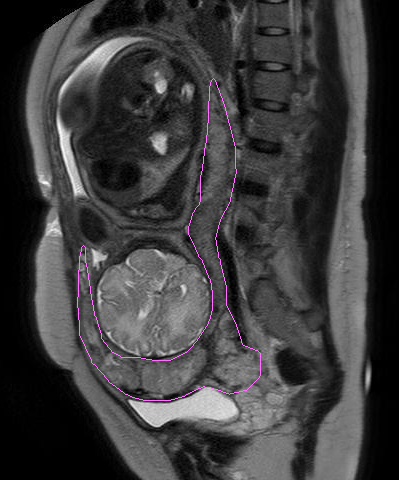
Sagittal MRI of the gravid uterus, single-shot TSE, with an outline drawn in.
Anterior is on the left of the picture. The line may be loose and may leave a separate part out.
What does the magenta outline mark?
The placenta accreta region of interest. It takes up about 7% of the picture's area. From top to bottom the region covers roughly 65% of the picture.